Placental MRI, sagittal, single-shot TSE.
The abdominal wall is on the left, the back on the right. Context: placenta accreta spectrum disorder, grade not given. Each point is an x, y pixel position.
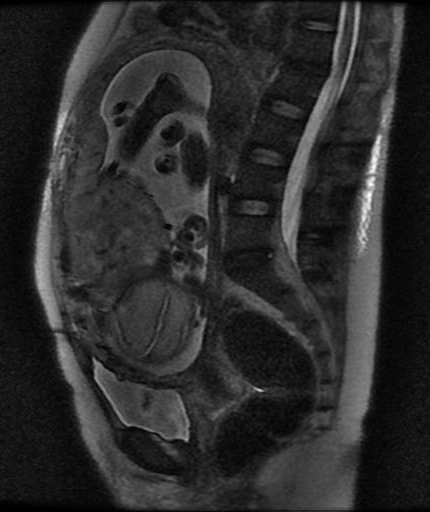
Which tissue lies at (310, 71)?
Maternal vertebral body.
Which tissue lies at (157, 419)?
Maternal bladder.
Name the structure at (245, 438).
Rectum or sigmoid colon.
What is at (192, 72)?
Amniotic fluid.
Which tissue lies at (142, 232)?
Placenta.